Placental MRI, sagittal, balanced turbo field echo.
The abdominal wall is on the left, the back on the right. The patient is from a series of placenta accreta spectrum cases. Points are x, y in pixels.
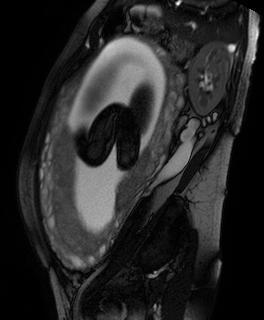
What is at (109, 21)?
Maternal bowel.
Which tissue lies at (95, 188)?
Amniotic fluid.
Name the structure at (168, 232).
Iliopsoas muscle.
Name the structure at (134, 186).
Placenta.